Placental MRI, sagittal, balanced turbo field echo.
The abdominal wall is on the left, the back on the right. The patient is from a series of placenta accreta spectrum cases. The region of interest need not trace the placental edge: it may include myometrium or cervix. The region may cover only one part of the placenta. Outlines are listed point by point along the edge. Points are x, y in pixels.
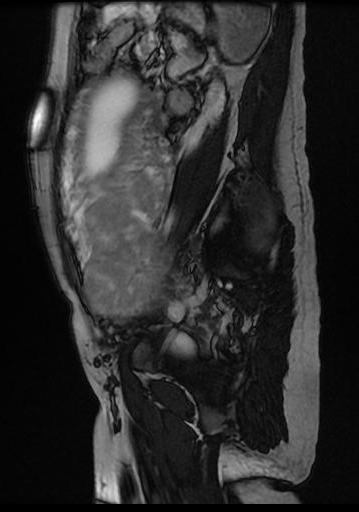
Position of the placental region of interest: outline 146,153 156,153 170,170 160,221 169,254 165,283 146,313 103,312 89,303 79,281 67,207 73,186 94,186 120,160.
From top to bottom the region covers roughly 30% of the picture.